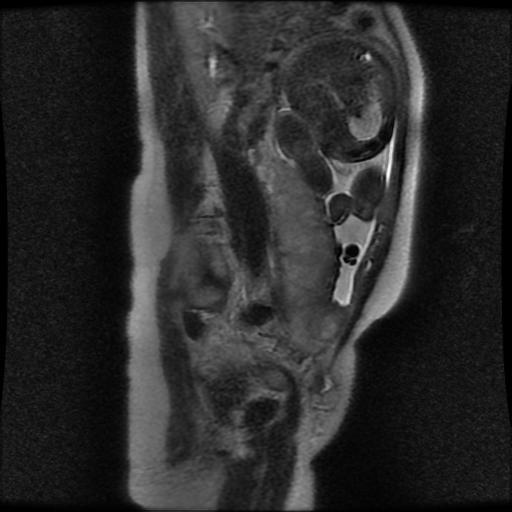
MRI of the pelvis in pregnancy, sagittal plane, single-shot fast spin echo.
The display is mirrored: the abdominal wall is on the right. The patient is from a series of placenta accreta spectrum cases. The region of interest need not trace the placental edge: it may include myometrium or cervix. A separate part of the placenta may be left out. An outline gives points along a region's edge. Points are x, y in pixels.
The region of interest for placenta accreta takes up about 4% of the picture's area.
{"region of interest for placenta accreta": "outline (260, 151) (253, 162) (271, 232) (269, 281) (280, 326) (301, 355) (317, 355) (344, 332) (351, 311) (335, 308) (331, 297) (336, 270) (328, 220) (294, 168)"}